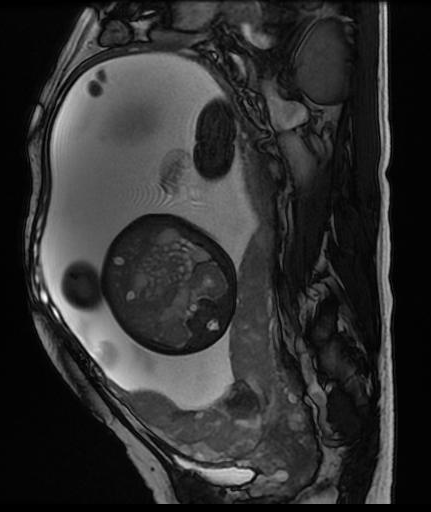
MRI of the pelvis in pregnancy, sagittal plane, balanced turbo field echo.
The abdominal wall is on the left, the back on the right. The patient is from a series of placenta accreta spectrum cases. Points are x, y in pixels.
Position of the maternal kidney: (318, 54).
Position of the paraspinal muscle: (357, 101) and (345, 188).
Position of the amniotic fluid: (104, 201) and (123, 368).
Position of the fetal trunk: (155, 275).
Position of the placenta: (252, 303) and (244, 401).